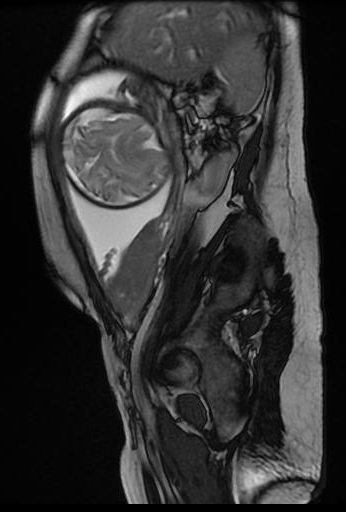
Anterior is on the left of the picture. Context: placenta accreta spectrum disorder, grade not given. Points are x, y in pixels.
Sagittal MRI of a pregnant patient, BTFE (balanced gradient echo).
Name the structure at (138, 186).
Fetal brain.
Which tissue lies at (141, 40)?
Maternal liver.
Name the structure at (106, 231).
Amniotic fluid.
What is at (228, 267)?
Hip bone.
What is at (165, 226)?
Myometrium.